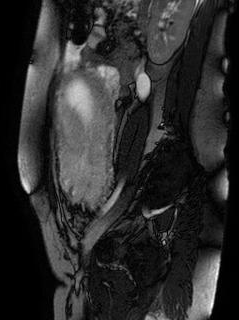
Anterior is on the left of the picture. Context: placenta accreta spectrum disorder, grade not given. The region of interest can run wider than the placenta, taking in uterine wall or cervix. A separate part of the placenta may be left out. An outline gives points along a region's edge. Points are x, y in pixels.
MRI of the pelvis in pregnancy, sagittal plane, BTFE (balanced gradient echo).
Position of the placental region of interest: outline 59,96 74,111 85,129 90,124 99,97 106,97 113,113 113,186 93,209 82,202 70,201 59,190 58,170 61,166 57,156 55,128.
The region takes up about 7% of the picture's area.